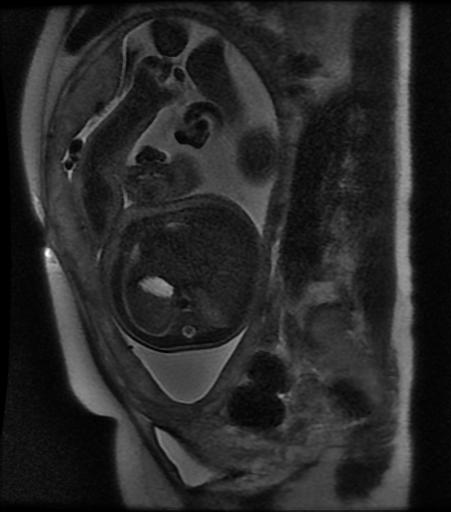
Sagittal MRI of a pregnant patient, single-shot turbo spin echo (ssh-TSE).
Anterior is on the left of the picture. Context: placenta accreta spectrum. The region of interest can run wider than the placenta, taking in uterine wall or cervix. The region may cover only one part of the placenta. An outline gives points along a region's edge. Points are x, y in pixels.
Measurements: The placental region of interest is at most about 10% as thick as it is long. From top to bottom the region covers roughly 85% of the picture.
Placental region of interest: outline (117, 28) (123, 49) (118, 81) (109, 100) (82, 123) (64, 146) (60, 156) (64, 182) (89, 249) (98, 297) (108, 323) (142, 368) (165, 394) (184, 403) (198, 402) (224, 384) (215, 415) (231, 427) (223, 451) (209, 454) (181, 442) (148, 416) (116, 382) (99, 344) (84, 291) (55, 235) (50, 217) (47, 145) (54, 110) (66, 82) (87, 52).